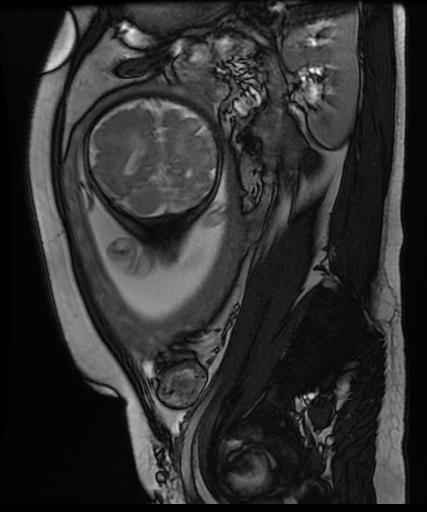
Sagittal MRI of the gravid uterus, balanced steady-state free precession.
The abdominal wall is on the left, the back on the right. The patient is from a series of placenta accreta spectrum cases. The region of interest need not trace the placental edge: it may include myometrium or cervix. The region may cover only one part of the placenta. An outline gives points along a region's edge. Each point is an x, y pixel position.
Placental region of interest: outline 77,123 73,168 82,213 99,267 126,309 149,324 169,319 190,305 211,277 222,254 228,165 233,154 242,207 242,238 239,264 230,292 198,333 184,336 159,356 139,356 126,346 107,321 83,276 64,215 60,178 64,154.
- The region fills about 4% of the picture.